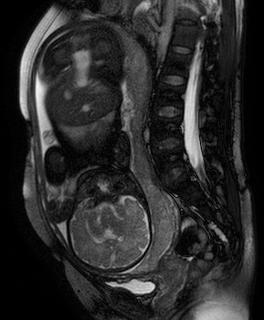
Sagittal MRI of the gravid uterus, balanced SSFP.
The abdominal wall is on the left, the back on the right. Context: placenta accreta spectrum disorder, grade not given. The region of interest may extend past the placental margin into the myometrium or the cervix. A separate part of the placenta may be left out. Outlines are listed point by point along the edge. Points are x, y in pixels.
The placenta accreta region of interest fills about 7% of the picture. At its thickest the region measures about 10% of its long extent.
Position of the placenta accreta region of interest: outline 115,23 125,27 137,38 152,72 151,96 142,137 158,182 170,194 178,208 178,230 172,251 175,256 189,262 187,281 180,292 161,291 155,280 132,275 154,243 155,226 150,201 133,168 135,153 131,126 138,110 128,88 128,48.